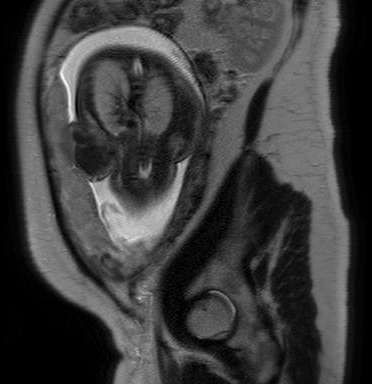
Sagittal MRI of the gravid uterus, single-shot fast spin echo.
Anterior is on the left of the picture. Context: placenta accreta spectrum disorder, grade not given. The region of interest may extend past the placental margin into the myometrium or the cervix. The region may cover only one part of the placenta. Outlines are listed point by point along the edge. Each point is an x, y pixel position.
Position of the placental region of interest: outline 46,68 57,74 68,108 67,123 61,132 61,149 67,163 92,194 95,213 115,250 84,251 66,224 55,193 41,121 39,85.
At its thickest the region measures about 20% of its long extent.